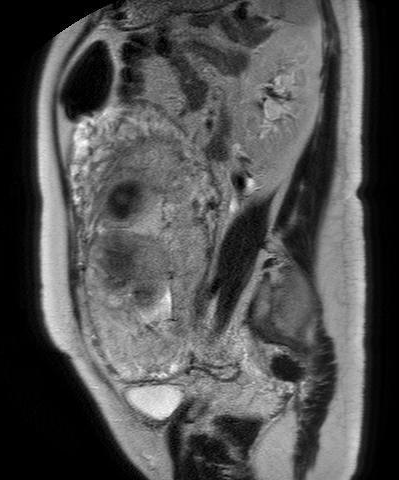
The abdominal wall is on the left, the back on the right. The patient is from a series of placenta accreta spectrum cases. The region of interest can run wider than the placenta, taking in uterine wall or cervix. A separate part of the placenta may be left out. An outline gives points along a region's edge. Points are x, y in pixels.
Sagittal MRI of a pregnant patient, single-shot turbo spin echo.
From top to bottom the placental region of interest covers roughly 50% of the picture. It takes up about 9% of the picture's area.
{"placental region of interest": "outline 163,129 195,141 208,161 218,189 216,224 194,298 192,351 184,366 172,375 129,381 103,360 88,327 77,270 80,240 94,226 101,270 116,300 132,305 147,327 166,322 174,299 159,193 142,176 111,169 137,132"}